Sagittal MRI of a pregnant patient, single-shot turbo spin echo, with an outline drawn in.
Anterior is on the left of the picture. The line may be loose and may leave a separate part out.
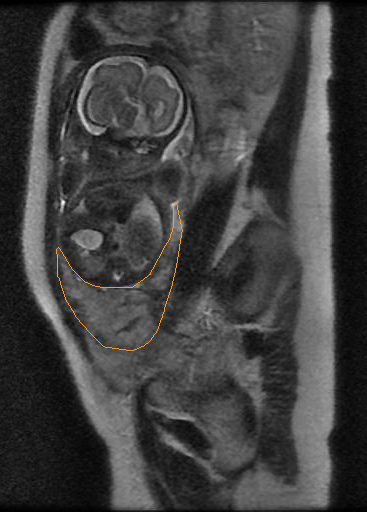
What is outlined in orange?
The placenta accreta region of interest. It fills about 3% of the picture. It is at most about 40% as thick as it is long.